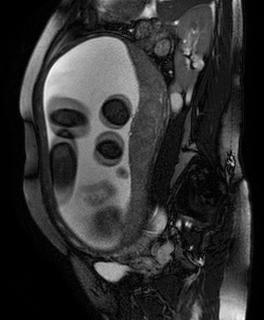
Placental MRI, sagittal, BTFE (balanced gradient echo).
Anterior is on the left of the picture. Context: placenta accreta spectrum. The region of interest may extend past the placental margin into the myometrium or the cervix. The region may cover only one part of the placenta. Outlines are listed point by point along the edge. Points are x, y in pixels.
Placenta accreta region of interest: outline 130,41 152,59 160,72 168,99 168,120 151,173 142,233 147,244 138,252 125,256 113,254 121,247 130,217 132,174 129,139 141,102 140,80 129,53.
At its thickest the region measures about 15% of its long extent.